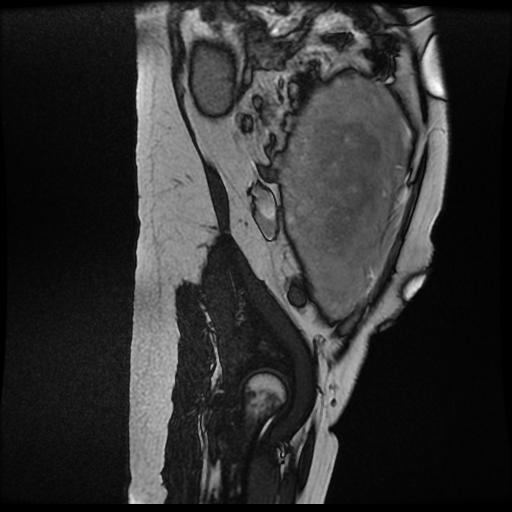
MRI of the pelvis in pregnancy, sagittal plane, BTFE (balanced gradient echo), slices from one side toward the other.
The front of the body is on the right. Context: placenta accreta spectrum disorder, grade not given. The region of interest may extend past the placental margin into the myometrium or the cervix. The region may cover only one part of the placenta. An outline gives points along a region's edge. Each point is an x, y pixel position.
Image 1: region of interest for placenta accreta, outline (359, 68) (338, 72) (312, 92) (275, 163) (285, 232) (329, 323) (347, 317) (377, 289) (414, 184) (408, 185) (410, 123) (387, 83).
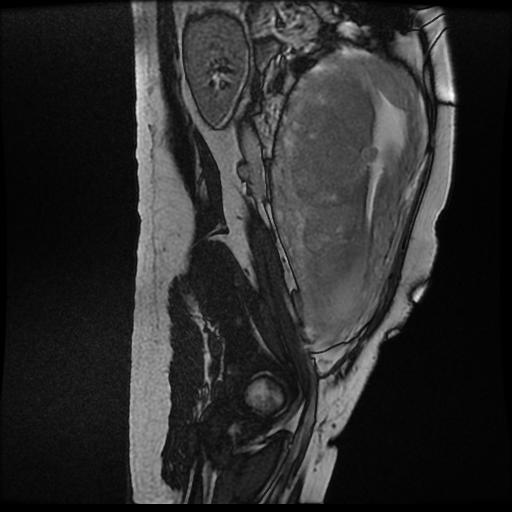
Image 2: region of interest, outline (332, 55) (288, 93) (270, 172) (275, 222) (298, 287) (296, 306) (317, 352) (351, 338) (377, 310) (428, 161) (428, 118) (416, 79) (398, 63) (364, 59) (378, 88) (407, 108) (410, 142) (400, 167) (379, 182) (372, 243) (363, 249) (369, 99) (346, 58).
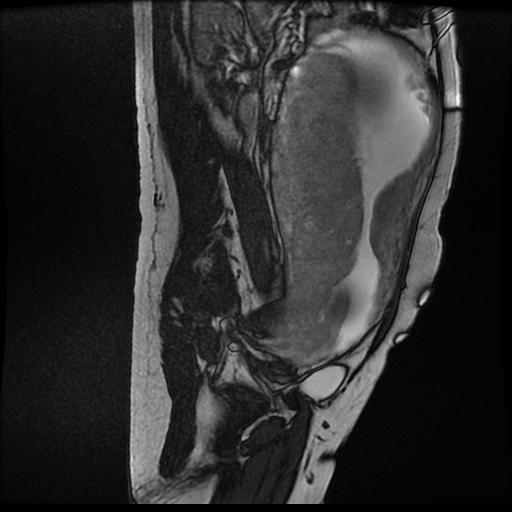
Image 3: region of interest, outline (329, 54) (303, 55) (291, 67) (270, 153) (284, 248) (280, 352) (298, 374) (327, 359) (347, 313) (348, 294) (339, 281) (353, 264) (361, 218) (360, 179) (347, 132) (352, 63).
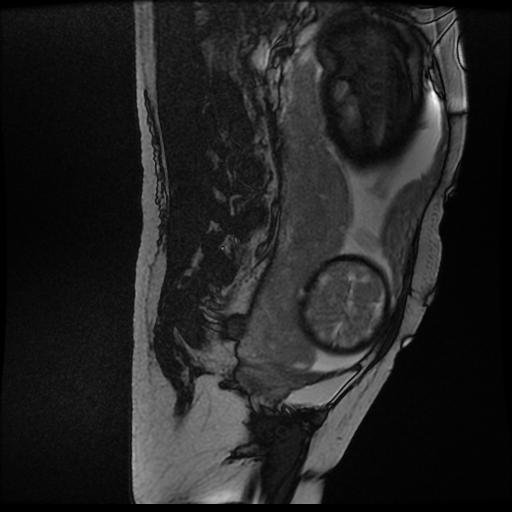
Image 4: region of interest, outline (305, 57) (281, 72) (281, 223) (235, 350) (239, 383) (256, 395) (284, 394) (321, 375) (308, 372) (315, 350) (295, 321) (295, 298) (313, 266) (340, 248) (349, 214) (347, 186) (324, 144) (313, 66).
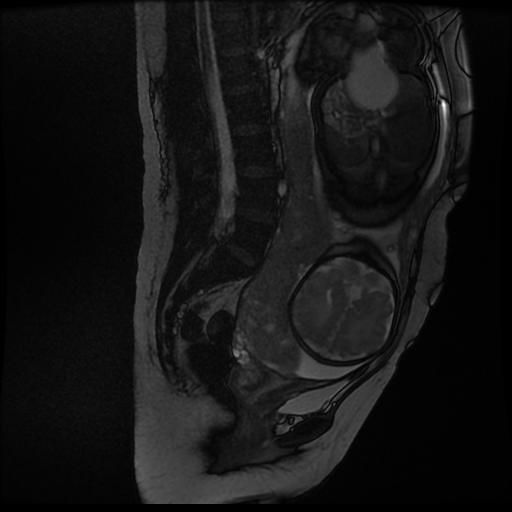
Image 5: region of interest, outline (286, 82) (278, 84) (275, 123) (286, 169) (287, 200) (264, 263) (242, 290) (232, 343) (237, 363) (227, 380) (240, 401) (253, 407) (272, 404) (327, 381) (295, 376) (299, 350) (291, 342) (283, 311) (295, 271) (325, 247) (331, 230) (309, 119) (300, 90).
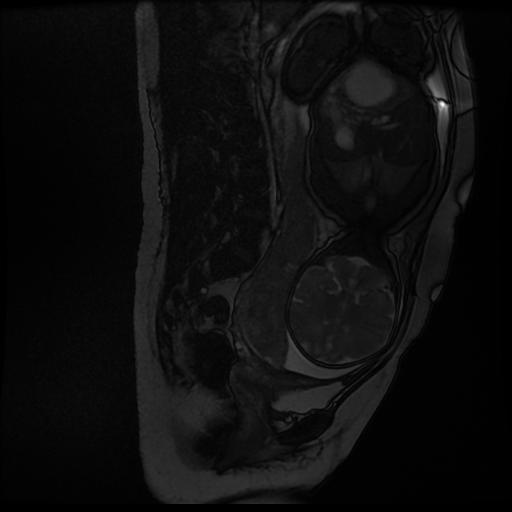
Image 6: region of interest, outline (299, 126) (277, 150) (284, 204) (281, 218) (268, 252) (244, 280) (233, 304) (230, 330) (238, 359) (231, 366) (229, 385) (239, 392) (274, 397) (286, 388) (281, 368) (286, 345) (283, 302) (290, 278) (312, 244) (314, 215) (302, 188) (299, 163) (303, 129).
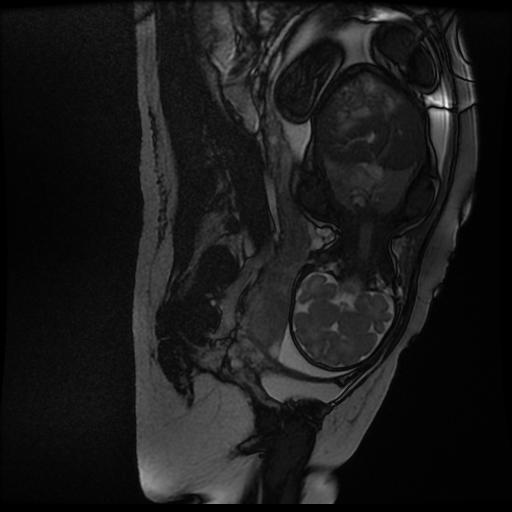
Image 7: region of interest, outline (272, 119) (265, 134) (265, 144) (278, 195) (277, 248) (240, 303) (238, 338) (228, 351) (231, 369) (244, 374) (270, 370) (277, 356) (286, 322) (290, 278) (308, 239) (304, 220) (296, 213) (286, 193) (288, 149).
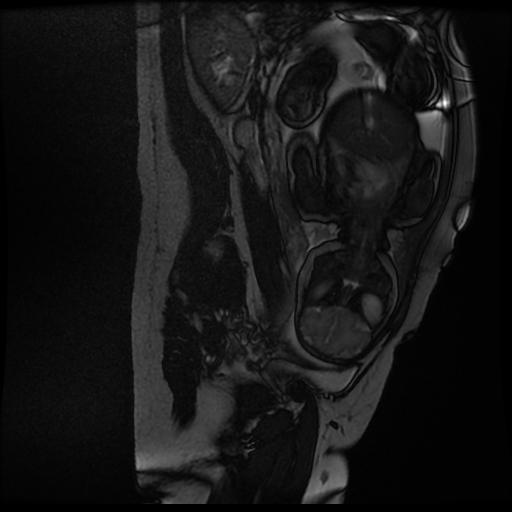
Image 8: region of interest, outline (264, 109) (258, 119) (263, 157) (292, 280) (307, 244) (286, 195) (275, 122).
The region is largest on image 2.